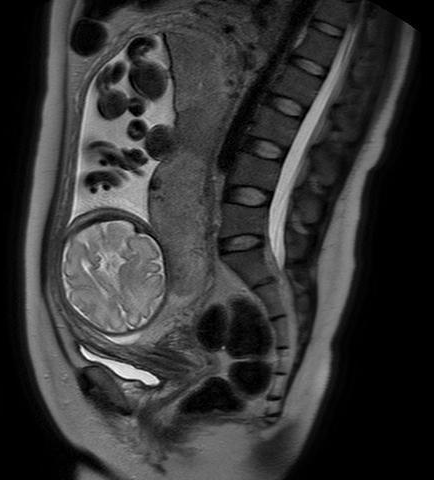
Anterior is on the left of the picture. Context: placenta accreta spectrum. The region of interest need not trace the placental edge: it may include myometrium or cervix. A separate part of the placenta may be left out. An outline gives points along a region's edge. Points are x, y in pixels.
Sagittal MRI of a pregnant patient, single-shot TSE.
- The placenta accreta region of interest spans about 65% of the picture's height.
- It fills about 8% of the picture.
Placenta accreta region of interest: outline 172,9 195,10 215,20 245,50 242,87 222,130 211,168 212,284 201,303 182,318 174,301 171,262 151,222 149,201 155,176 181,146 175,81 164,34.